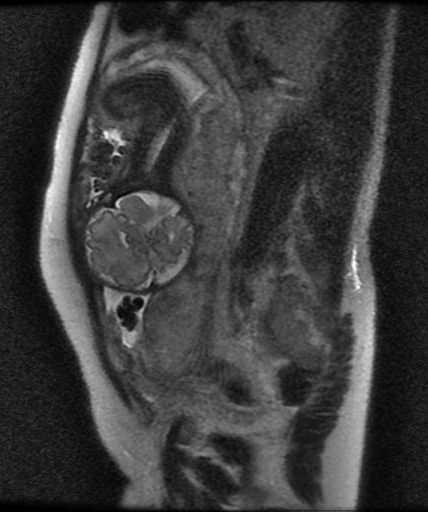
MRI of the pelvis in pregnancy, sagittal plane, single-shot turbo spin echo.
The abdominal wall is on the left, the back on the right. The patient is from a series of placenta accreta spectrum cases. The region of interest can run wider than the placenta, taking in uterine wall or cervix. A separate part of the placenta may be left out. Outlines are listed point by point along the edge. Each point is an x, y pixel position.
- The region of interest for placenta accreta takes up about 7% of the picture's area.
- At its thickest the region measures about 25% of its long extent.
Region of interest for placenta accreta: outline (211, 88) (244, 110) (231, 233) (205, 287) (211, 351) (198, 380) (150, 399) (129, 387) (110, 362) (107, 318) (116, 342) (133, 350) (152, 296) (197, 273) (195, 212) (175, 186) (181, 154).